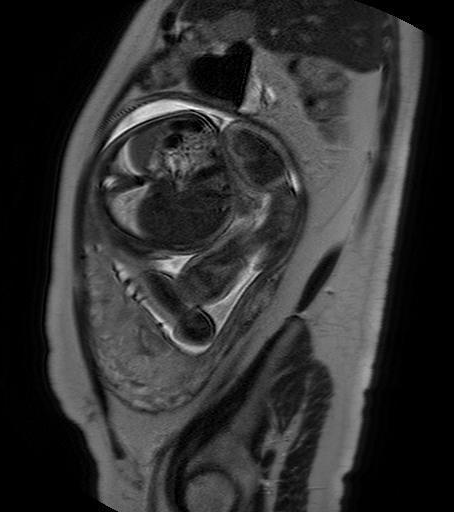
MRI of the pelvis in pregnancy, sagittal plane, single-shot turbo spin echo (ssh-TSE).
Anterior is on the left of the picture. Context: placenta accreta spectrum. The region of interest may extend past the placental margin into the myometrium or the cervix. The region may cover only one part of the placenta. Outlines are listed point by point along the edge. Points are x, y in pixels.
The region of interest for placenta accreta fills about 5% of the picture. At its thickest the region measures about 40% of its long extent.
Position of the region of interest for placenta accreta: outline (87, 232) (118, 285) (179, 353) (198, 357) (227, 342) (210, 374) (178, 406) (131, 407) (104, 385) (88, 339) (81, 285).